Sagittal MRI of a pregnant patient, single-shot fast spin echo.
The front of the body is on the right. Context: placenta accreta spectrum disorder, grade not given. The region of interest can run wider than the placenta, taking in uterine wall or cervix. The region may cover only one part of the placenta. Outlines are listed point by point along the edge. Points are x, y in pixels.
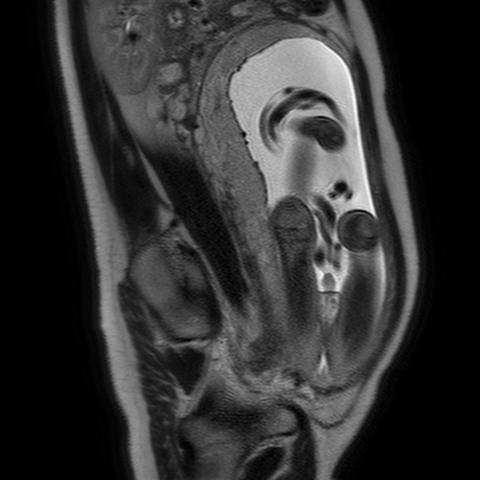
Measurements: The placental region of interest fills about 5% of the picture. At its thickest the region measures about 15% of its long extent.
Placental region of interest: outline 292,19 256,21 223,44 202,81 191,124 203,173 237,242 253,293 277,331 286,320 278,265 261,214 265,188 226,91 229,75 248,52 293,36 319,38.